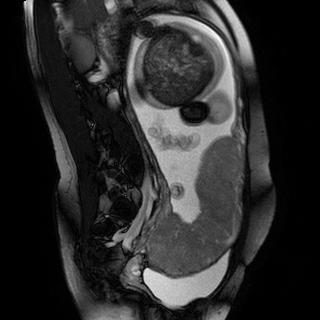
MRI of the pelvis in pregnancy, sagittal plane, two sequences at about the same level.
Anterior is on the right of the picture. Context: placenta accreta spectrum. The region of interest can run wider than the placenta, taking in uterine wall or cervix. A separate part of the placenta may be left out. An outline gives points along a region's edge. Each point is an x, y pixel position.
Image 1, balanced steady-state free precession: placental region of interest, outline 231,136 213,143 202,157 197,180 202,212 196,219 191,224 183,223 170,212 167,201 149,218 139,243 147,266 172,277 189,274 216,261 236,236 245,149 240,139.
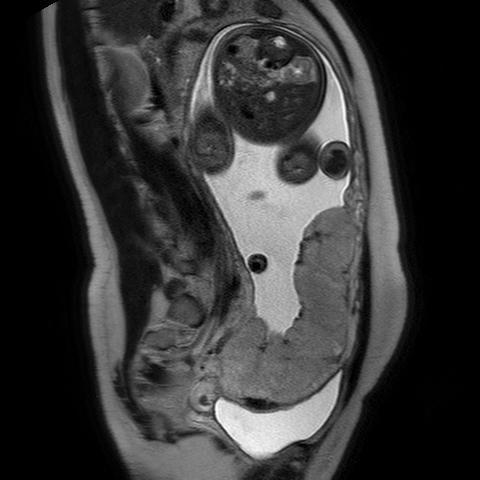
Image 2, single-shot TSE: region of interest, outline 337,206 306,228 296,267 303,314 286,339 270,334 265,340 246,278 197,363 219,394 255,409 295,403 319,391 347,362 360,302 362,243 356,215.